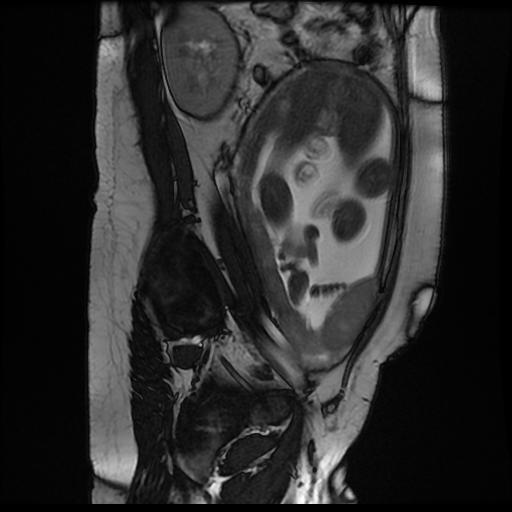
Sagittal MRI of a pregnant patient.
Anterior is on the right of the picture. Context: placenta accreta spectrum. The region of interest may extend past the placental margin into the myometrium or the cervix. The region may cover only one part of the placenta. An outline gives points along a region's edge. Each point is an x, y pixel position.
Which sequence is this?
Balanced steady-state free precession.
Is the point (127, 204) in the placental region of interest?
No, it lies outside the region.
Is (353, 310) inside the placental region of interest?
Yes, it lies within the region.
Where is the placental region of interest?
Placental region of interest: outline 244,194 236,195 238,221 270,314 285,332 292,346 294,362 304,370 336,365 372,314 378,296 376,279 363,279 345,291 331,309 324,327 310,332 300,323 287,301 258,217.